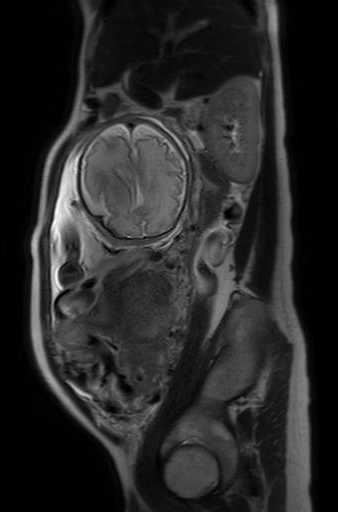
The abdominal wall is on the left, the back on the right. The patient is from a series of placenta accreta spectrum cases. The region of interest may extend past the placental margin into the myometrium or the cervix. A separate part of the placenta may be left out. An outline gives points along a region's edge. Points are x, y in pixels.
Sagittal MRI of a pregnant patient, single-shot fast spin echo.
The placenta accreta region of interest is at most about 60% as thick as it is long. It takes up about 11% of the picture's area.
Position of the placenta accreta region of interest: outline (188, 237) (191, 308) (167, 390) (144, 424) (108, 426) (52, 356) (48, 330) (57, 323) (56, 294) (104, 263).